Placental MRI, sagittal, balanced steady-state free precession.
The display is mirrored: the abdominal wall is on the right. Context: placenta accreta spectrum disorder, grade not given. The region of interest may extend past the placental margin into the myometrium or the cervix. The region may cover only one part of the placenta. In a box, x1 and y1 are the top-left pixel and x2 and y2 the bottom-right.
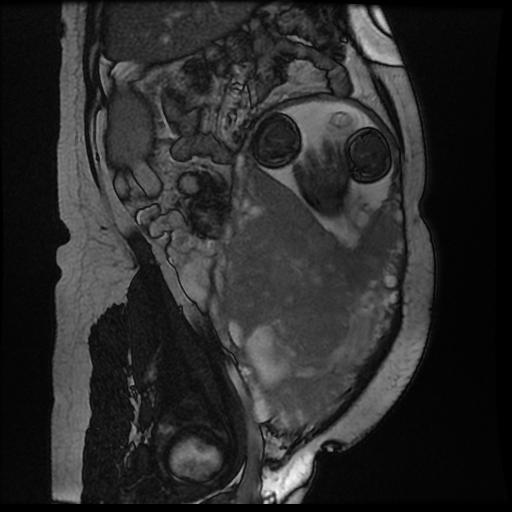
Position of the region of interest for placenta accreta: box x1=210 y1=156 x2=401 y2=428.
Measurements: The region spans about 55% of the picture's height.